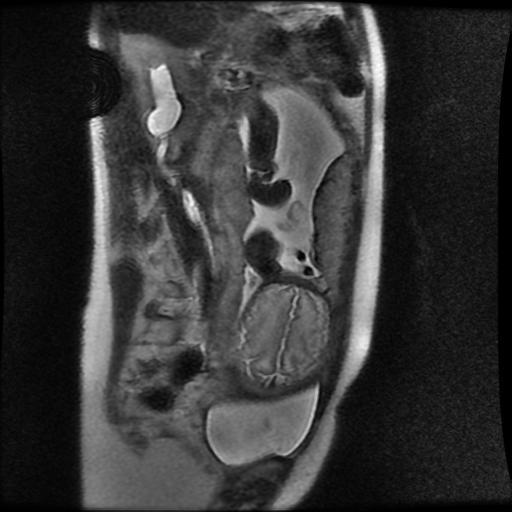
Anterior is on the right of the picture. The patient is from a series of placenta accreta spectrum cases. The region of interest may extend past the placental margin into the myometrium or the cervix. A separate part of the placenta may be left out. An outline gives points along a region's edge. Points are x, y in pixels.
MRI of the pelvis in pregnancy, sagittal plane, single-shot fast spin echo.
Position of the placental region of interest: outline (228, 120) (212, 171) (212, 248) (219, 278) (215, 324) (205, 373) (180, 393) (178, 408) (238, 394) (228, 377) (227, 356) (240, 299) (240, 235) (248, 218) (249, 193) (240, 147).
Measurements: The region is at most about 15% as thick as it is long. It takes up about 3% of the picture's area.